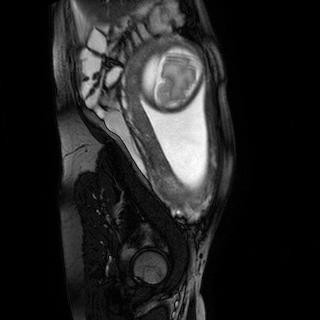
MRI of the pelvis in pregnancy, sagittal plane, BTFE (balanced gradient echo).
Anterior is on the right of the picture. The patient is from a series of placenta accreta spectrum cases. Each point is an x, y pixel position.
Position of the maternal bowel: (155, 17).
Position of the paraspinal muscle: (72, 46).
Position of the fetal brain: (154, 77).
Position of the amniotic fluid: (186, 146).
Position of the placenta: (151, 159).
Position of the myometrium: (198, 204).
Position of the iliopsoas muscle: (141, 206).
Position of the femoral head: (143, 262).